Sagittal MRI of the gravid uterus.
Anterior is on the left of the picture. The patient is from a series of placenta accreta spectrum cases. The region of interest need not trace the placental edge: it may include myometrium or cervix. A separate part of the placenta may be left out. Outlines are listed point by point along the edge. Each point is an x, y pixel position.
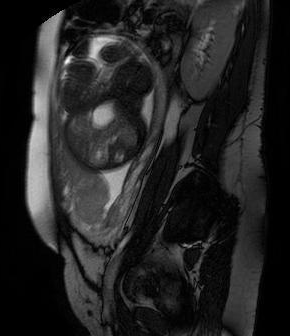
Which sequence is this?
BTFE (balanced gradient echo).
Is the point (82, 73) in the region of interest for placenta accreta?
No.
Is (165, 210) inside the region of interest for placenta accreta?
No, it lies outside the region.
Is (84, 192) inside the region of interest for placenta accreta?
Yes, it lies within the region.
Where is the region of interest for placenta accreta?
Region of interest for placenta accreta: outline 56,136 62,140 81,169 102,177 107,185 107,199 101,206 101,214 105,219 115,210 129,188 131,192 123,224 107,243 90,241 88,235 75,225 63,202.